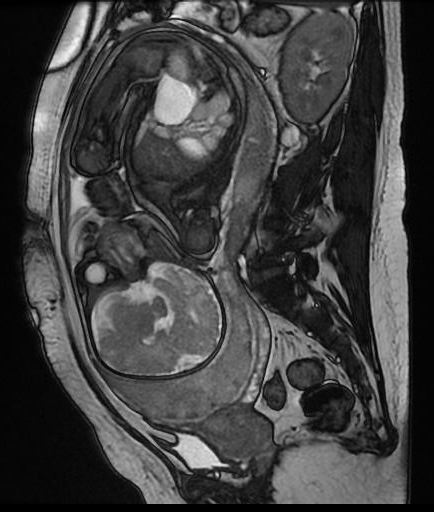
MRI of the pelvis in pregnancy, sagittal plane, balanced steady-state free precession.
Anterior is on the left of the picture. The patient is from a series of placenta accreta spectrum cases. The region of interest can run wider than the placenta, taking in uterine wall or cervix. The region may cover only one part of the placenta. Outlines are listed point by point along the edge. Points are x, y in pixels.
{"placenta accreta region of interest": "outline 256,75 267,92 278,135 275,161 236,264 243,285 268,324 267,366 253,408 270,421 272,440 258,455 240,460 195,434 160,426 144,417 120,400 93,362 104,372 130,381 164,381 211,368 221,356 233,326 231,301 220,288 219,266 230,225 241,139 251,113 248,90"}
The region is at most about 20% as thick as it is long. It fills about 8% of the picture.